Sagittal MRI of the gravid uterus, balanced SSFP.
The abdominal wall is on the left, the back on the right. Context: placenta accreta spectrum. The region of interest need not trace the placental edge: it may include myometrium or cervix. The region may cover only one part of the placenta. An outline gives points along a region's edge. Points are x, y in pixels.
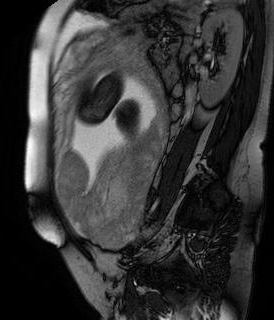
Position of the placental region of interest: outline 166,105 166,147 150,182 139,233 119,249 103,247 75,228 60,203 55,181 62,147 76,153 86,167 82,188 87,194 94,187 107,151 140,139.
- At its thickest the region measures about 40% of its long extent.
- From top to bottom the region covers roughly 45% of the picture.